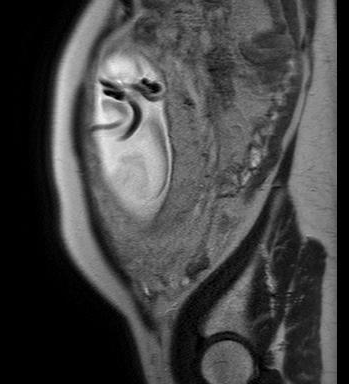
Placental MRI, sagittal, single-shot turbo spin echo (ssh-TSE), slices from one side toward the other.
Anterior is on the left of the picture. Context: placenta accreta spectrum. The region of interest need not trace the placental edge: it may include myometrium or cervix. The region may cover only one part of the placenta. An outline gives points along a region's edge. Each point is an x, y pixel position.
Image 1: placenta accreta region of interest, outline 145,40 167,48 194,69 208,95 216,148 202,247 176,289 164,289 149,272 152,229 174,173 174,145 167,128 166,73 142,50.
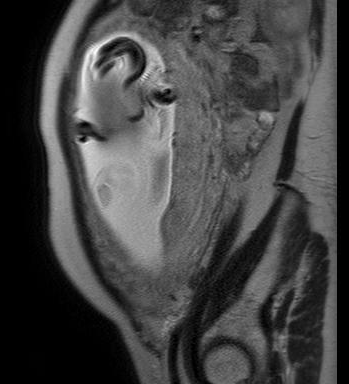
Image 2: region of interest, outline 167,37 177,37 199,55 217,87 227,176 210,232 186,283 167,274 162,240 162,215 172,203 178,108 178,93 163,56 162,38.
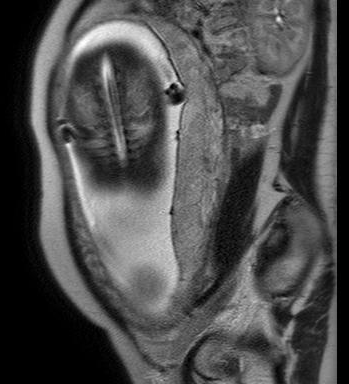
Image 3: region of interest, outline 152,19 182,25 198,42 215,81 226,120 230,152 220,201 212,277 188,309 176,313 173,298 182,279 177,263 172,210 182,117 188,96 169,48 154,31.
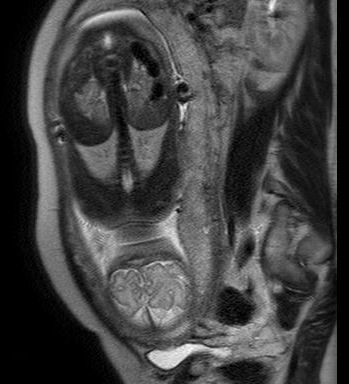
Image 4: region of interest, outline 155,14 176,15 195,28 210,74 217,112 214,196 221,248 219,291 214,309 195,327 197,285 178,228 180,207 192,169 186,128 195,89 194,83 184,77 175,61 169,42 152,21.
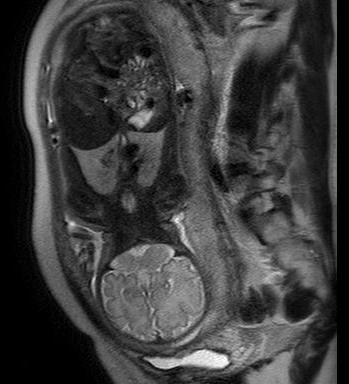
Image 5: region of interest, outline 182,19 190,23 201,41 207,63 203,134 207,179 216,210 229,236 239,280 231,321 243,329 243,344 230,349 204,346 197,339 213,314 213,290 210,266 200,255 186,223 194,184 184,161 184,126 193,91 176,66 168,36 168,31.
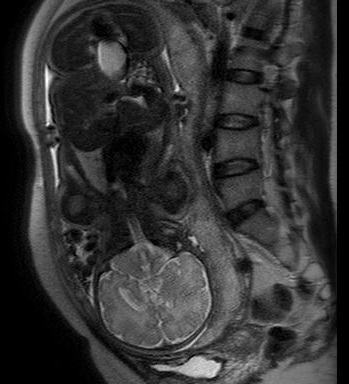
Image 6: region of interest, outline 168,11 174,12 197,33 203,52 206,95 200,147 216,207 251,267 250,286 238,319 257,337 260,349 249,359 200,352 190,347 210,326 215,295 208,256 186,219 197,195 197,183 186,165 183,151 183,130 191,95 173,70 166,31.
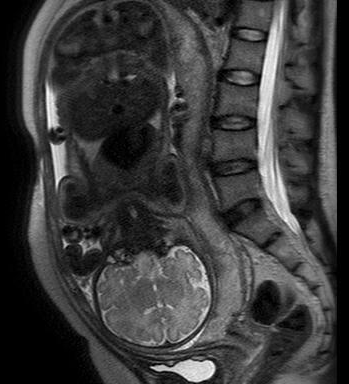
Image 7: region of interest, outline 173,8 182,12 207,51 213,83 200,158 219,218 250,261 252,287 244,315 251,324 266,327 275,339 270,353 245,370 222,355 201,355 192,348 207,332 219,285 212,254 189,217 191,176 179,150 180,62.
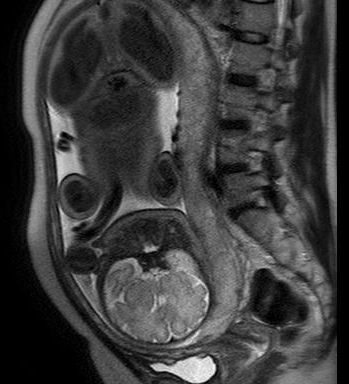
Image 8: region of interest, outline 153,0 169,3 188,19 209,49 216,70 207,164 209,192 252,265 247,296 250,316 276,328 274,345 251,367 231,369 220,351 194,346 205,329 213,302 212,268 204,236 187,207 184,170 175,151 174,132 182,69 180,44 159,7 150,2.
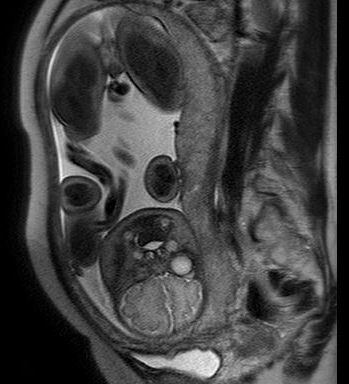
Image 9: region of interest, outline 132,2 163,4 190,24 225,75 227,99 213,207 219,239 233,250 239,270 241,317 260,322 277,340 262,364 224,359 190,340 210,306 211,287 205,255 185,208 176,135 190,99 186,68 164,20 124,4.
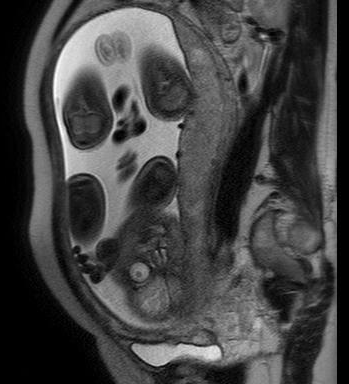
Image 10: region of interest, outline 172,9 217,49 228,69 239,114 214,193 214,231 228,249 232,284 206,321 191,325 182,325 188,301 188,252 178,174 182,129 197,100 198,84 181,47.
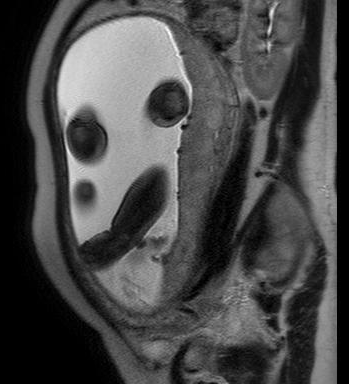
Image 11: region of interest, outline 171,16 190,28 213,52 228,74 237,95 237,107 230,155 205,212 191,276 176,302 164,309 165,260 173,253 183,231 181,153 195,96 173,35.
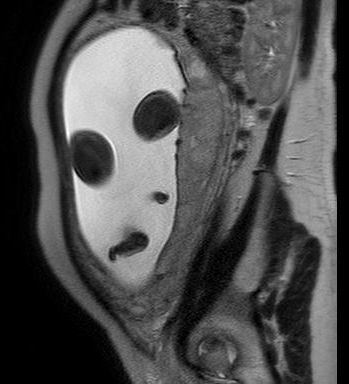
Image 12: region of interest, outline 165,24 180,30 217,72 229,92 237,125 228,171 180,301 146,318 129,315 126,306 151,282 175,226 177,160 189,87.